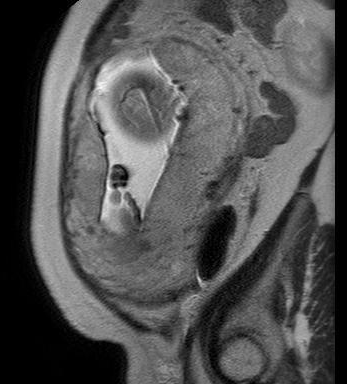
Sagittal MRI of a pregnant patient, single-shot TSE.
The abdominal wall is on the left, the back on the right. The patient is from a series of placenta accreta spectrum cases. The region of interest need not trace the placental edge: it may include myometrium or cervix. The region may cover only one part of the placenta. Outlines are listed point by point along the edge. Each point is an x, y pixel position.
- The placental region of interest takes up about 17% of the picture's area.
- From top to bottom the region covers roughly 65% of the picture.
Position of the placental region of interest: outline (175, 38) (217, 58) (237, 79) (247, 108) (242, 143) (236, 172) (207, 225) (185, 287) (170, 297) (130, 297) (101, 290) (78, 265) (63, 231) (65, 182) (80, 128) (85, 116) (90, 117) (106, 149) (98, 218) (119, 239) (128, 240) (140, 231) (191, 102) (159, 64) (160, 41).